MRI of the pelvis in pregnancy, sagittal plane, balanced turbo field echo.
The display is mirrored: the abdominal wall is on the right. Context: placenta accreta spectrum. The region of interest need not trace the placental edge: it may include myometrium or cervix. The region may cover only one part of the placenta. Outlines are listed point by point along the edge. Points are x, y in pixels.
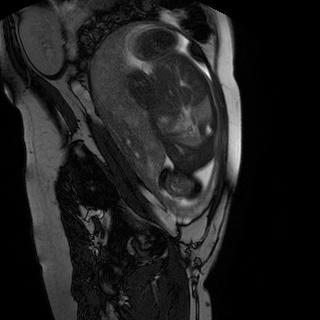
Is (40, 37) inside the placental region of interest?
No, it is outside.
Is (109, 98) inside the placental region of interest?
Yes.
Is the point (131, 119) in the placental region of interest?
Yes, it is inside.
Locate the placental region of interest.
Placental region of interest: outline (127, 24) (114, 29) (100, 45) (90, 64) (90, 89) (99, 117) (137, 177) (150, 190) (155, 187) (163, 155) (143, 110) (125, 88) (123, 41).